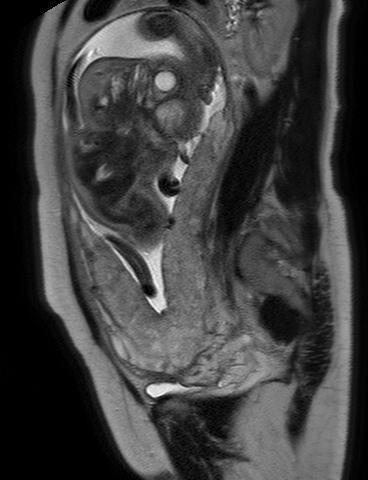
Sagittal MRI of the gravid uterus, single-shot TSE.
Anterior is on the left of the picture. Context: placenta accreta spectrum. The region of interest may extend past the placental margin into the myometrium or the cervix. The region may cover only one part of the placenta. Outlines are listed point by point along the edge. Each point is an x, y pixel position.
Position of the placental region of interest: outline 227,107 234,134 206,227 218,282 236,323 218,348 172,378 146,377 114,353 69,236 69,206 163,318 169,302 163,266 167,229 188,165.
From top to bottom the region covers roughly 55% of the picture. It fills about 11% of the picture.